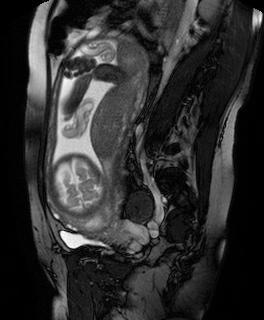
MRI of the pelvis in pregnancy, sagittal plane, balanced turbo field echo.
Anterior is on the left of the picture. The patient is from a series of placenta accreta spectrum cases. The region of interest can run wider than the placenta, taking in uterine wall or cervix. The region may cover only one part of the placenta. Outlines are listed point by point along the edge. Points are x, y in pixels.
- The placental region of interest fills about 5% of the picture.
- From top to bottom the region covers roughly 45% of the picture.
Position of the placental region of interest: outline 120,35 131,36 143,48 147,62 147,92 141,113 130,132 125,152 125,182 115,184 94,150 92,126 95,111 105,94 125,83 128,76 118,56.